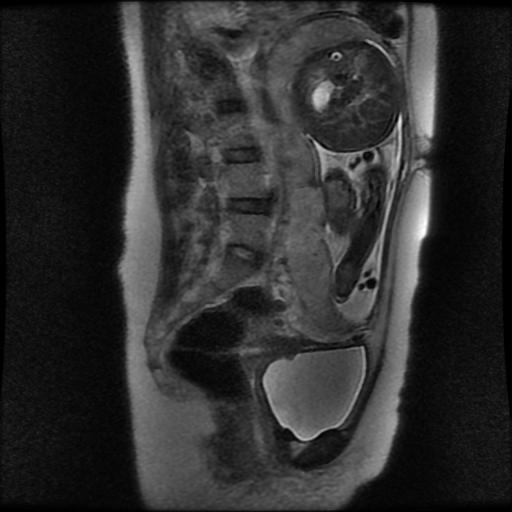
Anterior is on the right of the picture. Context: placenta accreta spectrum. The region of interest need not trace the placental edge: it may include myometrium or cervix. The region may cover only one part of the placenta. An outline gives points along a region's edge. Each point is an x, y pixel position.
Placental MRI, sagittal, single-shot turbo spin echo (ssh-TSE).
The placental region of interest is at most about 20% as thick as it is long.
Position of the placental region of interest: outline 340,11 280,30 260,64 262,111 278,147 284,193 269,262 273,306 261,321 248,322 244,343 256,353 341,342 353,332 331,299 314,161 288,106 288,82 303,53 370,35.